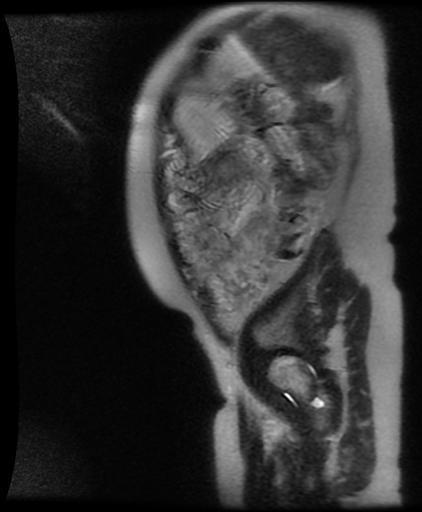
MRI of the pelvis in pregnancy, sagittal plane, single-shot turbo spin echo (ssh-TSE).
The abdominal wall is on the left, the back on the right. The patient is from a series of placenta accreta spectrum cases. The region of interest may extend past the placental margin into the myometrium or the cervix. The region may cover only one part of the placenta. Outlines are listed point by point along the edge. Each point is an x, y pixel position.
Placental region of interest: outline (170, 181) (191, 199) (203, 218) (226, 235) (243, 230) (250, 215) (265, 204) (279, 214) (276, 249) (246, 303) (221, 305) (187, 265) (173, 238).
The region is at most about 45% as thick as it is long. From top to bottom the region covers roughly 25% of the picture.